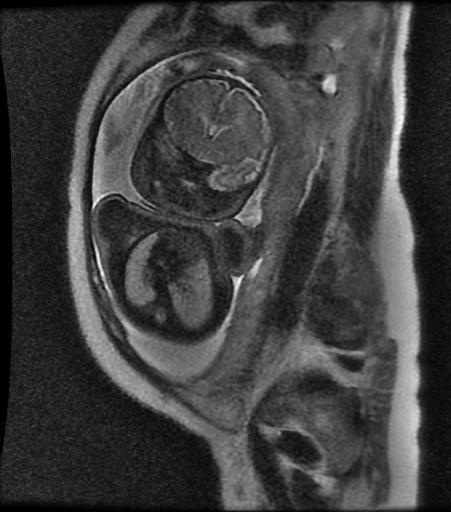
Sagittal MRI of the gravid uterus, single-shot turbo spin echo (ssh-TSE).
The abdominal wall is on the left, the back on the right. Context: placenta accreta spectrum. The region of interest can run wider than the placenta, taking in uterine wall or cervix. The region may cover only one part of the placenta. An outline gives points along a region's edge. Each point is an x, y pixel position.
{"placenta accreta region of interest": "outline 251,66 270,70 288,84 304,149 301,178 265,301 262,346 242,386 212,395 188,391 220,356 243,281 250,266 265,252 268,192 282,159 279,124 267,90 247,77"}
The region spans about 65% of the picture's height.